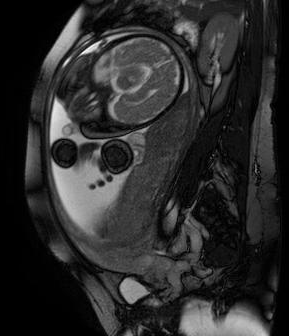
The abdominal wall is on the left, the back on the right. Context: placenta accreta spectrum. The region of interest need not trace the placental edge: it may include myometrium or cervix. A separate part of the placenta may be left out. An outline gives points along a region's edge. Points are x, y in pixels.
Sagittal MRI of the gravid uterus, balanced turbo field echo.
The placenta accreta region of interest fills about 8% of the picture.
Placenta accreta region of interest: outline (188, 90) (200, 93) (198, 115) (189, 147) (153, 228) (151, 263) (144, 272) (127, 272) (95, 262) (84, 251) (98, 238) (95, 230) (99, 220) (118, 203) (134, 168) (145, 162) (149, 131) (170, 115).